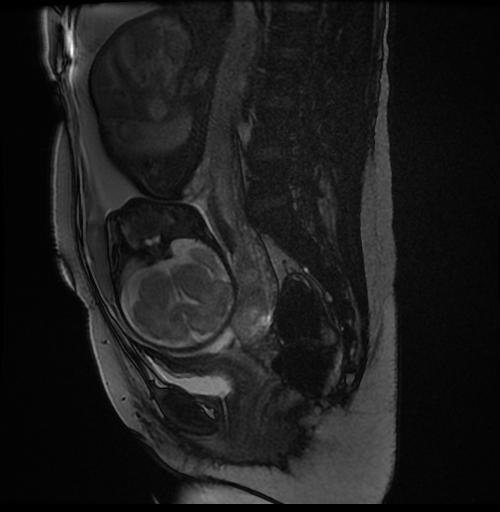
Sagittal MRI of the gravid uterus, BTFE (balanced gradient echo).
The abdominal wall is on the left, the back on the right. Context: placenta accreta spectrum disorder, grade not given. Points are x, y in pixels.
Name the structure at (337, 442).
Subcutaneous fat.
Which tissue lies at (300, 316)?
Rectum or sigmoid colon.
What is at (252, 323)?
Placenta.
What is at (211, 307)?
Fetal brain.
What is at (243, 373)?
Cervix.